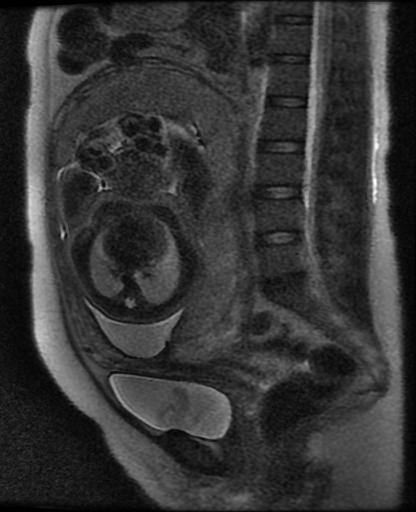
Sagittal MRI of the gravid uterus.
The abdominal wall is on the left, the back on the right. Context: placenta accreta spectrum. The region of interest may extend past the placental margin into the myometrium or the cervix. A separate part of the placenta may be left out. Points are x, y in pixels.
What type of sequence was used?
Single-shot fast spin echo.
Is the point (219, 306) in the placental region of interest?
Yes.
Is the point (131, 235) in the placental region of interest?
No, it lies outside the region.